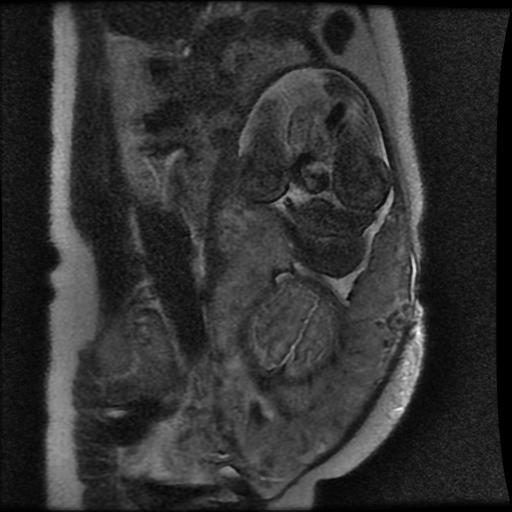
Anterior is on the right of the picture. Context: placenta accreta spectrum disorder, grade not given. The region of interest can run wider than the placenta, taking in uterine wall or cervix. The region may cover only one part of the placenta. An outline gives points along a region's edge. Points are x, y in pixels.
MRI of the pelvis in pregnancy, sagittal plane, single-shot turbo spin echo (ssh-TSE).
Position of the placenta accreta region of interest: outline (225, 184) (217, 199) (218, 224) (229, 262) (216, 288) (212, 320) (216, 421) (250, 468) (272, 479) (296, 473) (333, 445) (393, 348) (403, 317) (399, 198) (373, 233) (367, 270) (346, 291) (345, 327) (330, 359) (295, 387) (263, 391) (243, 364) (240, 324) (268, 277) (285, 269) (289, 253) (282, 225) (265, 204) (239, 199).
The region fills about 10% of the picture.